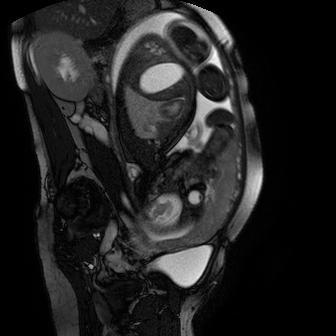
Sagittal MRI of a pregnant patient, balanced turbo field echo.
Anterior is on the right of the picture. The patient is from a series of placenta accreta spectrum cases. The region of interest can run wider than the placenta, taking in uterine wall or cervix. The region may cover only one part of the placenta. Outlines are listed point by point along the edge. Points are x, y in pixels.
{"placenta accreta region of interest": "outline 238,128 235,138 217,160 216,177 210,185 205,214 179,240 167,240 158,243 160,249 203,243 221,227 239,193 241,145"}
The region is at most about 20% as thick as it is long.